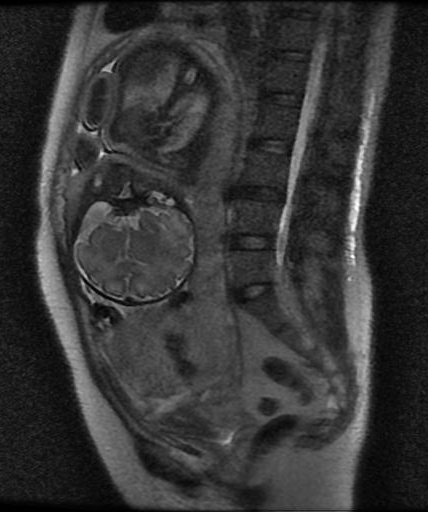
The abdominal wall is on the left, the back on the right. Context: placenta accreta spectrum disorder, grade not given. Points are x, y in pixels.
Placental MRI, sagittal, single-shot turbo spin echo (ssh-TSE).
Position of the maternal vertebral body: (270, 50), (268, 101) and (265, 168).
Position of the fetal brain: (122, 250).
Position of the placenta: (188, 371).
Position of the subcutaneous fat: (313, 468).